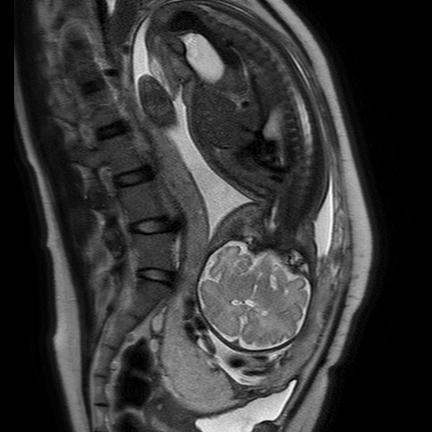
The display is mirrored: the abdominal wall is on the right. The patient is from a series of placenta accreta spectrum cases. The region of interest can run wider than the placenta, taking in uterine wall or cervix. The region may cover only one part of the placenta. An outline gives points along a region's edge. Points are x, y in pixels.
MRI of the pelvis in pregnancy, sagittal plane, single-shot turbo spin echo.
{"placental region of interest": "outline (145, 124) (159, 169) (183, 215) (181, 263) (174, 294) (152, 323) (156, 384) (145, 416) (153, 421) (190, 421) (273, 392) (291, 381) (329, 316) (333, 306) (333, 276) (328, 259) (325, 260) (315, 311) (300, 340) (269, 379) (256, 386) (237, 385) (217, 369) (185, 328) (185, 302) (205, 246) (206, 209) (173, 141) (157, 127)"}
From top to bottom the region covers roughly 70% of the picture. It fills about 7% of the picture.